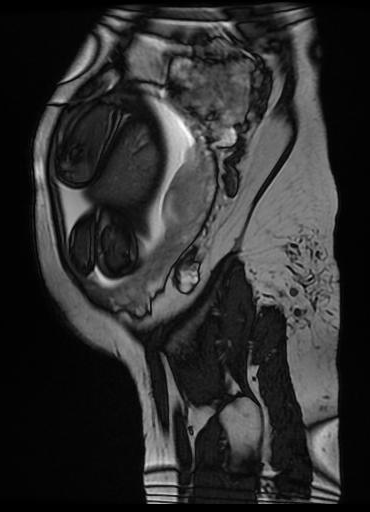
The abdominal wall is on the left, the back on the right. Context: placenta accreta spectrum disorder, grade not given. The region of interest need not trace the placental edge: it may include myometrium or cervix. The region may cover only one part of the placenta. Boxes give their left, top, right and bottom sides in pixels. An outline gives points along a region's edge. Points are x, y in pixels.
MRI of the pelvis in pregnancy, sagittal plane, balanced SSFP, slices from one side toward the other.
Image 1: region of interest for placenta accreta, box left=163, top=141, right=218, bottom=242.
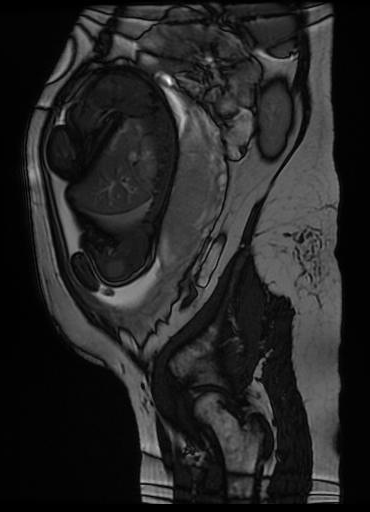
Image 2: region of interest, outline (192, 104) (205, 110) (220, 135) (227, 169) (220, 205) (194, 261) (161, 295) (159, 239).
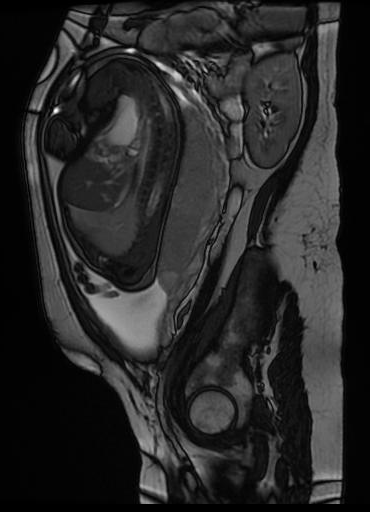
Image 3: region of interest, outline (187, 85) (215, 115) (227, 181) (199, 275) (169, 311) (158, 261) (185, 154).
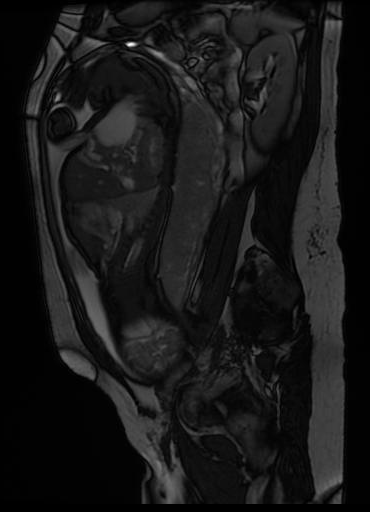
Image 4: region of interest, outline (189, 72) (223, 130) (224, 173) (216, 212) (181, 308) (170, 300) (162, 262) (179, 187).
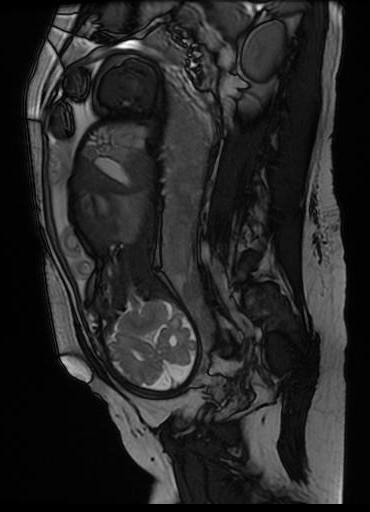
Image 5: region of interest, outline (178, 65) (214, 111) (212, 146) (195, 228) (195, 244) (197, 263) (214, 312) (216, 330) (204, 371) (199, 374) (203, 344) (181, 292) (169, 278) (161, 254) (168, 86).
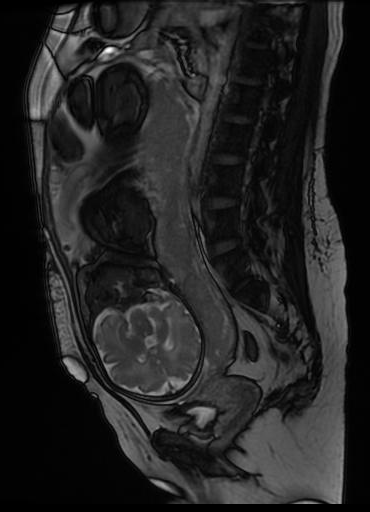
Image 6: region of interest, outline (162, 72) (198, 98) (190, 176) (194, 240) (214, 271) (240, 332) (226, 375) (256, 384) (261, 392) (249, 409) (236, 414) (217, 403) (180, 403) (204, 381) (204, 337) (196, 309) (154, 247) (153, 197) (141, 153) (154, 88).
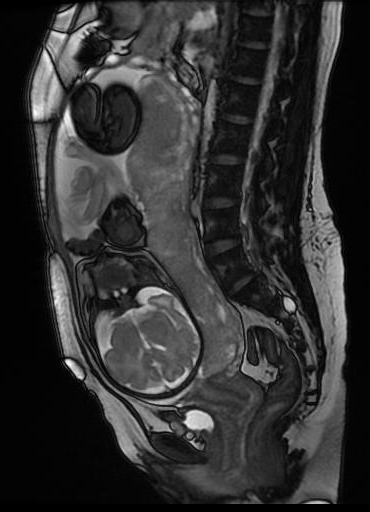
Image 7: region of interest, outline (158, 73) (192, 90) (202, 108) (193, 222) (218, 288) (242, 320) (238, 370) (262, 390) (252, 412) (180, 400) (198, 383) (208, 353) (203, 325) (191, 294) (150, 242) (141, 189) (128, 164) (143, 114) (143, 78).
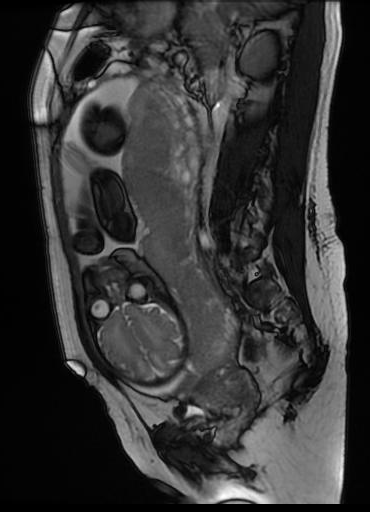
Image 8: region of interest, outline (151, 77) (174, 82) (189, 99) (202, 139) (200, 243) (230, 303) (236, 357) (252, 384) (250, 397) (231, 411) (209, 412) (173, 394) (191, 355) (192, 326) (176, 292) (142, 251) (141, 209) (126, 173) (130, 98).
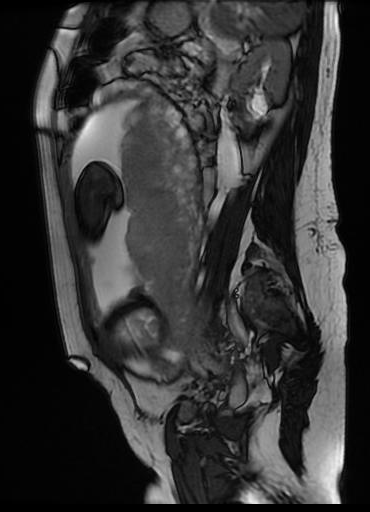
Image 9: region of interest, box left=124, top=93, right=202, bottom=378.
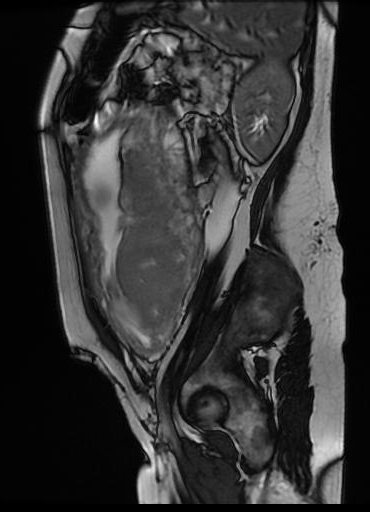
Image 10: region of interest, box left=110, top=103, right=202, bottom=358.